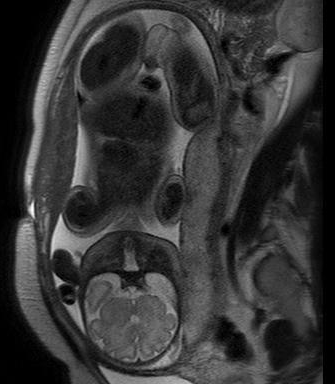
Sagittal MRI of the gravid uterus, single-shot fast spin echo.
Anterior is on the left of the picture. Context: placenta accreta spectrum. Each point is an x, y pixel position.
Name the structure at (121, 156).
Fetal trunk.
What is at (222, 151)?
Myometrium.
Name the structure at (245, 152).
Iliopsoas muscle.
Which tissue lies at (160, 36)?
Fetal limb.
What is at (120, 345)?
Fetal brain.